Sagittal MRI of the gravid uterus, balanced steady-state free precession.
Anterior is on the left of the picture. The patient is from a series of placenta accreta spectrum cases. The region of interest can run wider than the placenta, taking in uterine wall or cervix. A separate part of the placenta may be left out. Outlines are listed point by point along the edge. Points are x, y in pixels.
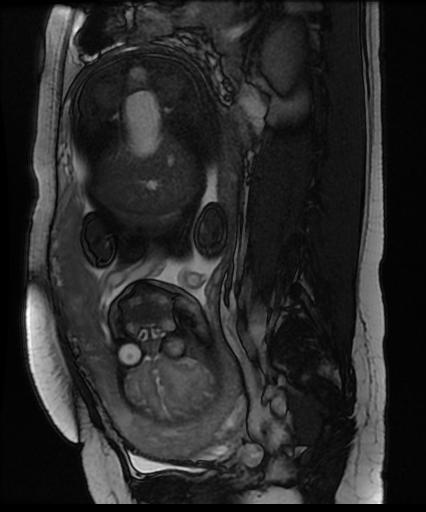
The placenta accreta region of interest fills about 6% of the picture. It spans about 55% of the picture's height.
Position of the placenta accreta region of interest: outline (67, 171) (75, 187) (75, 246) (97, 293) (104, 345) (120, 401) (144, 421) (170, 429) (205, 418) (221, 400) (223, 390) (219, 325) (238, 365) (244, 393) (241, 416) (216, 457) (156, 457) (125, 446) (88, 384) (72, 351) (50, 260) (53, 226).